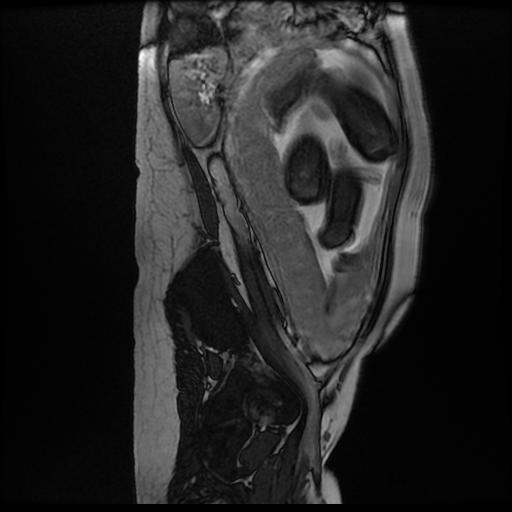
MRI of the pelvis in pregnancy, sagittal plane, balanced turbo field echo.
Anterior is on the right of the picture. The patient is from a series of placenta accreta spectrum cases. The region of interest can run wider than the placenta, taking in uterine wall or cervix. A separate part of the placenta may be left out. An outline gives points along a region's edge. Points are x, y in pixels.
- From top to bottom the placental region of interest covers roughly 60% of the picture.
- It takes up about 7% of the picture's area.
Placental region of interest: outline (281, 44) (260, 51) (240, 69) (228, 97) (223, 151) (293, 332) (308, 355) (327, 362) (354, 340) (374, 294) (382, 261) (383, 225) (382, 219) (365, 250) (340, 275) (329, 311) (322, 277) (285, 192) (258, 108) (261, 94) (283, 58).